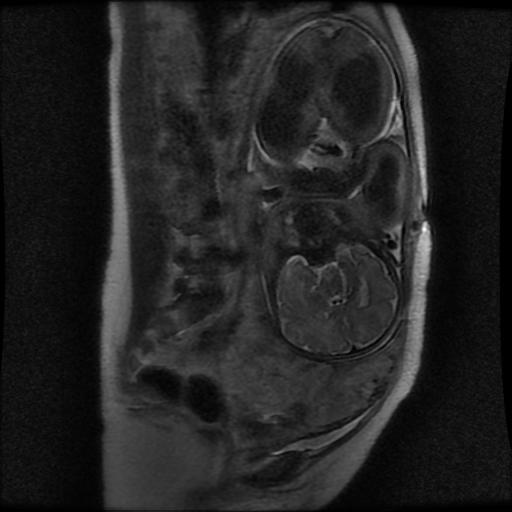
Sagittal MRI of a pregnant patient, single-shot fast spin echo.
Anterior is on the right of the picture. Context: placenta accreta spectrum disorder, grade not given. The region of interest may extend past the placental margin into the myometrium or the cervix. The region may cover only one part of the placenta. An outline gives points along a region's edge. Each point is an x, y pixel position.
The placenta accreta region of interest fills about 6% of the picture. From top to bottom the region covers roughly 55% of the picture.
Placenta accreta region of interest: outline 251,171 238,208 247,245 244,297 223,357 228,415 242,447 283,445 335,429 375,403 390,379 400,337 394,350 344,366 295,355 274,337 252,241.